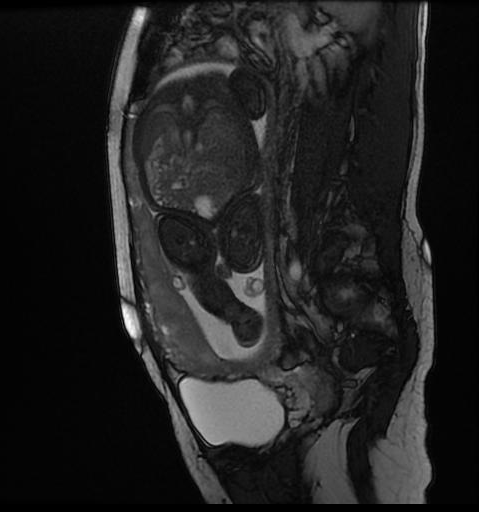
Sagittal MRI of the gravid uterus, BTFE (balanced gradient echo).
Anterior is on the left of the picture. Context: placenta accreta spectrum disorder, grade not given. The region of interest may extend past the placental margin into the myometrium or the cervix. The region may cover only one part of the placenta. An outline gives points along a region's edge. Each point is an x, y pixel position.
The placental region of interest is at most about 15% as thick as it is long.
Placental region of interest: outline (134, 123) (131, 143) (141, 191) (175, 291) (191, 319) (209, 347) (226, 361) (255, 357) (273, 339) (275, 360) (281, 367) (309, 368) (332, 376) (338, 386) (336, 399) (312, 421) (301, 425) (288, 422) (274, 389) (257, 378) (203, 382) (178, 373) (152, 333) (136, 271) (125, 187) (125, 131).